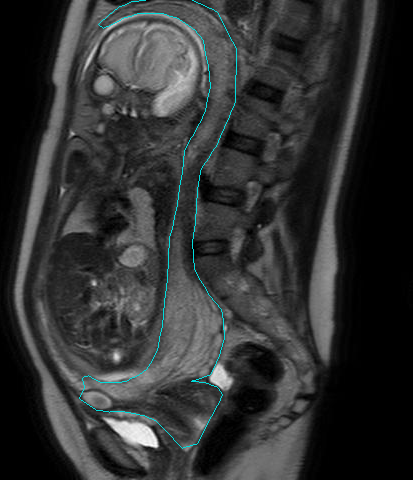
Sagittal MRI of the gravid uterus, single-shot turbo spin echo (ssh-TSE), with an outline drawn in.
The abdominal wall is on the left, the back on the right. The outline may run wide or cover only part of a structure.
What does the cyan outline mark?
The placental region of interest. It fills about 9% of the picture. At its thickest the region measures about 15% of its long extent.